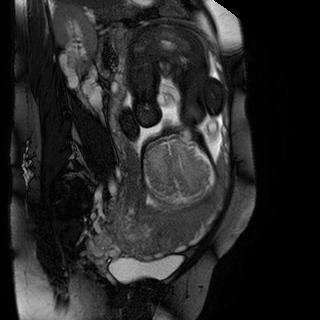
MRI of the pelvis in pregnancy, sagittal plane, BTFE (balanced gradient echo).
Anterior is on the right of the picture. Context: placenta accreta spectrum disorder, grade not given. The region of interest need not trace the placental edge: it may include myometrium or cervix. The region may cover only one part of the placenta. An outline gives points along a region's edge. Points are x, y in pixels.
Position of the placental region of interest: outline 118,140 114,142 121,180 116,200 110,201 103,237 110,261 120,256 153,260 194,246 223,206 230,165 227,144 220,153 218,185 211,198 194,209 171,214 147,203 134,153.
- From top to bottom the region covers roughly 40% of the picture.